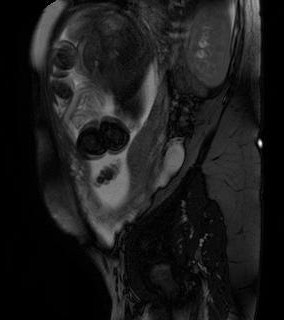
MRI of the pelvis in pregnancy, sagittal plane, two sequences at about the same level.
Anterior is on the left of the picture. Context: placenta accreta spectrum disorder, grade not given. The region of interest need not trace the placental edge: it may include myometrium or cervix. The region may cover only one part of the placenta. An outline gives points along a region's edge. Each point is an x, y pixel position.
Image 1, BTFE (balanced gradient echo): placental region of interest, outline 168,116 160,167 151,195 147,202 128,218 109,240 93,228 81,205 69,156 86,164 88,182 93,197 99,205 105,211 117,211 123,203 130,185 128,165 130,145 149,121.
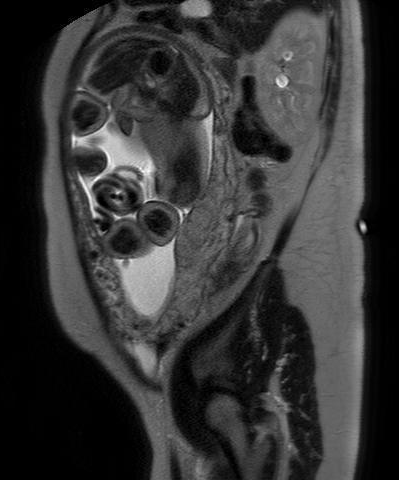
Image 2, single-shot TSE: region of interest, outline 222,178 234,181 236,216 228,239 205,266 195,305 182,324 154,340 131,337 116,329 96,290 89,264 92,234 112,260 122,288 137,308 144,316 158,317 176,290 176,229 205,189.